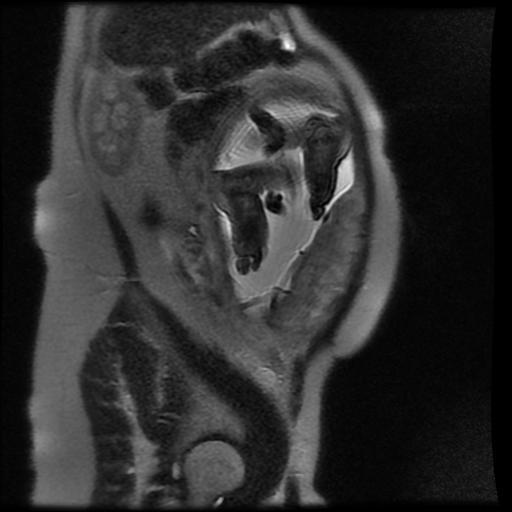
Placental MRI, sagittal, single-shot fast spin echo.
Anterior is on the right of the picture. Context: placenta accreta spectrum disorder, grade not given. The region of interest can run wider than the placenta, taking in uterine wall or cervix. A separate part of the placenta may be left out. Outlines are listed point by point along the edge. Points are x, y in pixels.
From top to bottom the placenta accreta region of interest covers roughly 30% of the picture. At its thickest the region measures about 30% of its long extent.
Position of the placenta accreta region of interest: outline 358,188 335,205 290,291 278,303 271,325 292,336 303,334 314,331 335,308 354,257 361,203.